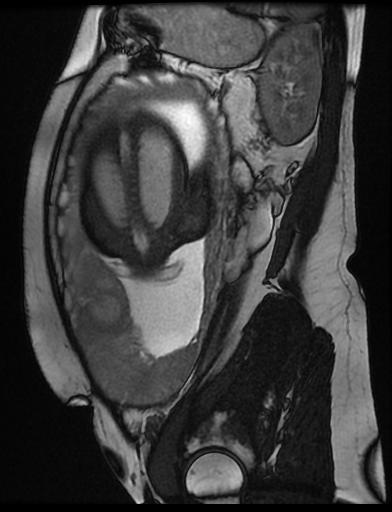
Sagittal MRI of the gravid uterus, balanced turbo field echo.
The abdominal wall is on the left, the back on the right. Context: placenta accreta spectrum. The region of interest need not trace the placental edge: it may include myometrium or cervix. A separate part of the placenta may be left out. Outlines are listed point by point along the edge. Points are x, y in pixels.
The placental region of interest spans about 35% of the picture's height.
Placental region of interest: outline 73,233 82,234 124,291 128,320 143,360 150,365 179,348 195,345 190,372 162,405 133,408 115,402 95,385 64,303 59,257 63,239.